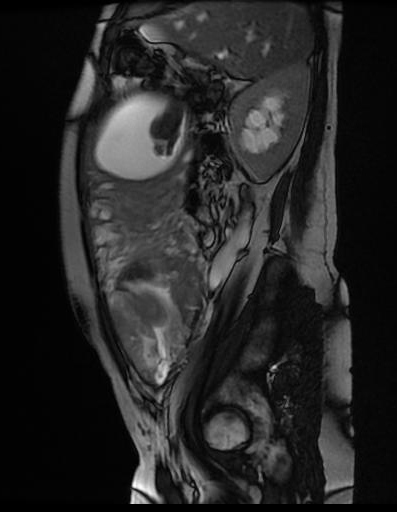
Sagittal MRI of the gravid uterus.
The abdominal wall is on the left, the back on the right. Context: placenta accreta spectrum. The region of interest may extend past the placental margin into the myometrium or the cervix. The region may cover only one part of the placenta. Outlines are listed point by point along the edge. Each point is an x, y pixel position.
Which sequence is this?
Balanced steady-state free precession.
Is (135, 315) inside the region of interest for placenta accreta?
Yes, it is inside.
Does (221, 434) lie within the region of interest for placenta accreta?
No, it lies outside the region.
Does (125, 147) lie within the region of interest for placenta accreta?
No.
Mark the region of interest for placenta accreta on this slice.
Region of interest for placenta accreta: outline 167,242 193,245 207,282 206,300 181,359 164,383 152,385 143,379 122,341 108,297 123,290 137,295 156,293 164,302 164,321 150,330 160,356 168,356 166,329 172,318 180,317 174,298 152,282 118,279 137,255.